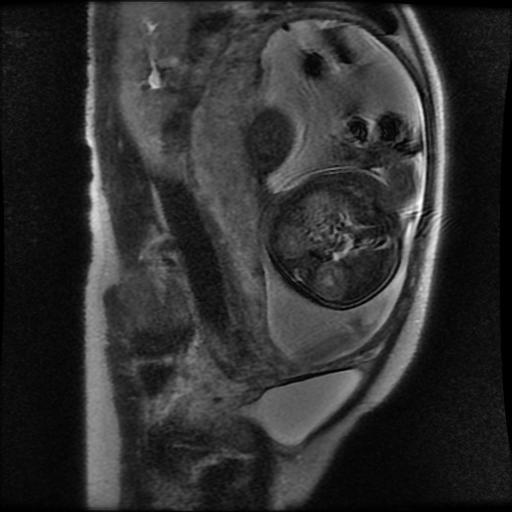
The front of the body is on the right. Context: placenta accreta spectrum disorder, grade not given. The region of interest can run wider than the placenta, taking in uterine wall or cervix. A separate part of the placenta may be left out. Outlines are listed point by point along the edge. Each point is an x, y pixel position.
MRI of the pelvis in pregnancy, sagittal plane.
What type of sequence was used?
Single-shot turbo spin echo (ssh-TSE).
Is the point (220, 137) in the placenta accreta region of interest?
Yes, it is inside.
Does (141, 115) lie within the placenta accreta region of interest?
No.
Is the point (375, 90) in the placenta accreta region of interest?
No, it is outside.
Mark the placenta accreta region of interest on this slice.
Placenta accreta region of interest: outline 256,27 234,33 208,79 191,154 193,194 221,270 235,360 253,389 308,376 306,367 277,352 267,332 254,184 243,149 256,100.